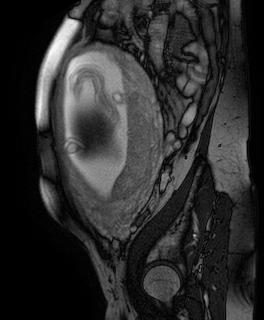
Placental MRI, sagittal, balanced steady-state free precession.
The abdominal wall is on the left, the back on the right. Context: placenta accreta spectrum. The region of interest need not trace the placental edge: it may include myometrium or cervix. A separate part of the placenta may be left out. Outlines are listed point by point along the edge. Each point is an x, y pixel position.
Region of interest for placenta accreta: outline 110,48 131,56 150,79 165,143 151,193 126,239 115,235 111,240 100,233 98,226 112,198 114,182 125,166 129,135 124,73 111,59.
The region takes up about 7% of the picture's area. From top to bottom the region covers roughly 60% of the picture.